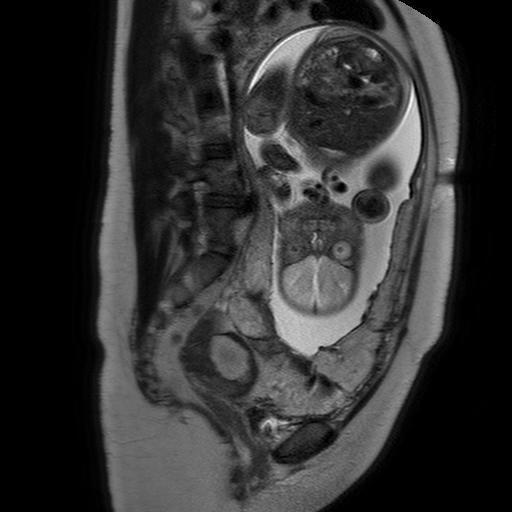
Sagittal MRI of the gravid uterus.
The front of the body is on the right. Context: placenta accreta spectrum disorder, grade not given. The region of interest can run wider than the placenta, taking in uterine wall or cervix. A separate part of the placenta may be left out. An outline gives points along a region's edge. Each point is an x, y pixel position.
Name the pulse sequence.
Single-shot fast spin echo.
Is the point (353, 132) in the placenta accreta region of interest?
No, it lies outside the region.
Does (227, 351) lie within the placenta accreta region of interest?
Yes.
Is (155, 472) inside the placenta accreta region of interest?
No.
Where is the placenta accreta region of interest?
Placenta accreta region of interest: outline (265, 198) (230, 279) (196, 325) (186, 354) (200, 384) (215, 396) (283, 418) (317, 415) (358, 389) (374, 362) (393, 310) (412, 211) (406, 201) (394, 228) (388, 278) (366, 318) (330, 350) (302, 359) (279, 344) (264, 307) (272, 225).